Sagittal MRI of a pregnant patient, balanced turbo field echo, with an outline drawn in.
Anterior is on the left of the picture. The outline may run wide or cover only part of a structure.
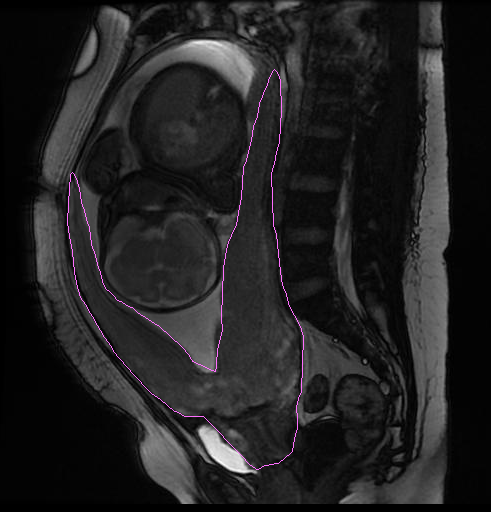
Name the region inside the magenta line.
The placenta accreta region of interest. It spans about 75% of the picture's height. It fills about 11% of the picture.